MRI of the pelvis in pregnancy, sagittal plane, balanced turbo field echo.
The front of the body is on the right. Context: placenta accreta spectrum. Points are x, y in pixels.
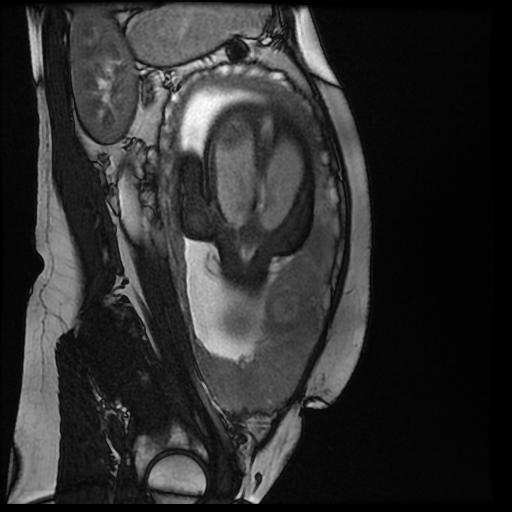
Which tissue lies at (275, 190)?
Fetal limb.
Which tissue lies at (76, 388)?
Gluteal muscle.
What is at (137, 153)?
Maternal bowel.
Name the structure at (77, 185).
Paraspinal muscle.
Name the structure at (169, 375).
Iliopsoas muscle.